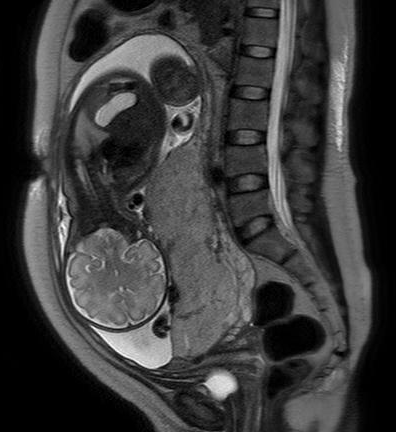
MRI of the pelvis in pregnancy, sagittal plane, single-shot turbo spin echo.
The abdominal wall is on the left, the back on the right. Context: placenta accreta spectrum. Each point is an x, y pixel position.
Position of the maternal bowel: (213, 27) and (92, 33).
Position of the amniotic fluid: (137, 53).
Position of the fetal trunk: (124, 150).
Position of the placenta: (211, 280).
Position of the fetal brain: (146, 297) and (104, 303).
Position of the rectum or sigmoid colon: (286, 337).
Position of the cervix: (201, 363).
Position of the maternal bladder: (220, 386).